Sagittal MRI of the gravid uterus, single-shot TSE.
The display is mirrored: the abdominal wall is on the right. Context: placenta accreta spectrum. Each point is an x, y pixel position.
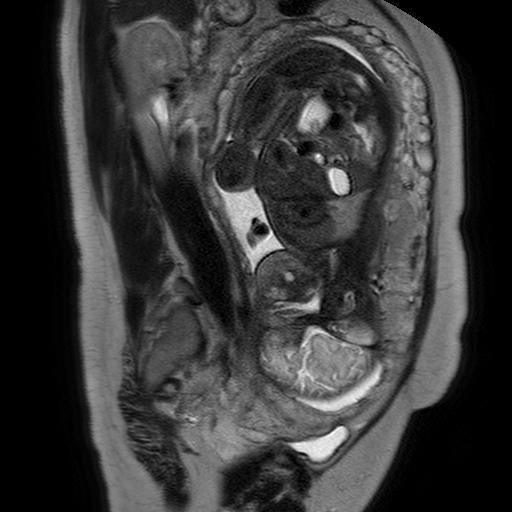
{"fetal trunk": "(307, 203)", "amniotic fluid": "(242, 207)", "paraspinal muscle": "(135, 212)", "placenta": "(405, 223)", "fetal limb": "(354, 254)", "iliopsoas muscle": "(212, 273)", "subcutaneous fat": "(106, 299)", "myometrium": "(257, 383)", "rectum or sigmoid colon": "(247, 478)"}